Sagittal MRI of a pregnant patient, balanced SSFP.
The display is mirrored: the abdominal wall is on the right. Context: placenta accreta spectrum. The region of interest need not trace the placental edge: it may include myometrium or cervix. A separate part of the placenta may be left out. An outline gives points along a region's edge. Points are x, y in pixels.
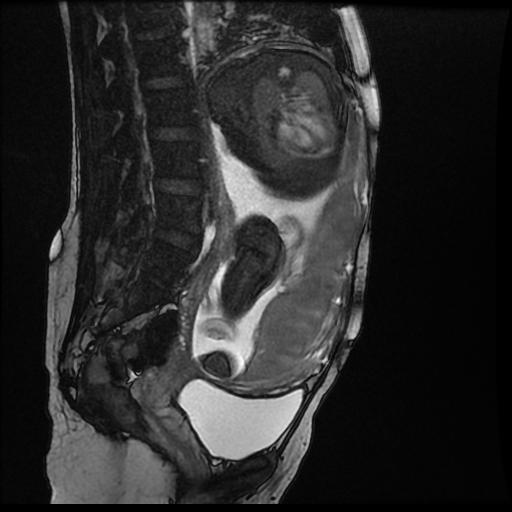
Position of the placental region of interest: outline 355,170 326,208 296,280 266,308 255,349 241,375 213,383 253,395 281,395 315,377 331,348 345,304 363,221 363,193.
The region fills about 5% of the picture.